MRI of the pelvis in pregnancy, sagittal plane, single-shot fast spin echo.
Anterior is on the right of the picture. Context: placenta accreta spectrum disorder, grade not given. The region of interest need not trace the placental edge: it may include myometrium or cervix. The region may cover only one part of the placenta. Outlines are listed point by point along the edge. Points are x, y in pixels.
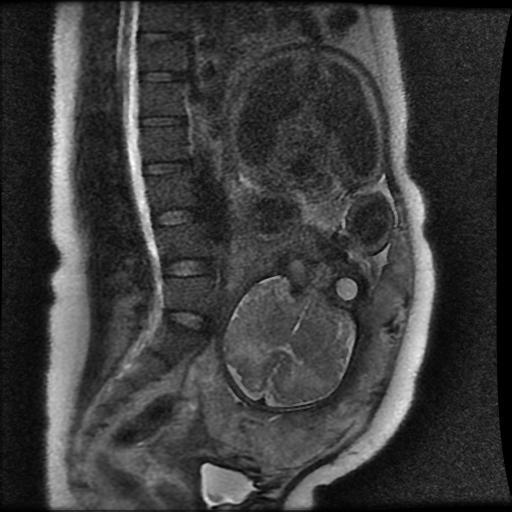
{"placental region of interest": "outline 401,224 397,224 369,304 363,342 348,381 325,411 274,418 244,410 225,387 206,341 186,373 181,410 161,445 179,462 202,459 258,477 279,477 343,432 370,400 399,336 410,298 410,259"}
The region takes up about 7% of the picture's area.